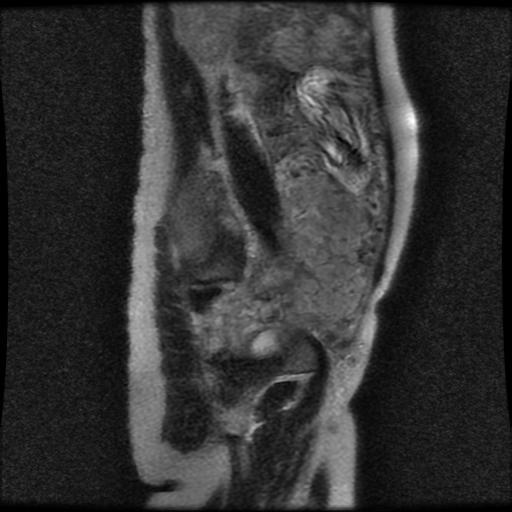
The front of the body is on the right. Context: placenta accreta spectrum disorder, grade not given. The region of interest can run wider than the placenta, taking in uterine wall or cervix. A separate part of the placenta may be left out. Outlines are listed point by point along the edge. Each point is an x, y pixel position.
Sagittal MRI of a pregnant patient, single-shot fast spin echo.
Position of the placenta accreta region of interest: outline 310,172 284,193 287,243 251,283 253,296 274,321 301,320 340,333 362,305 386,216 379,198 352,195.
- The region spans about 30% of the picture's height.
- It takes up about 5% of the picture's area.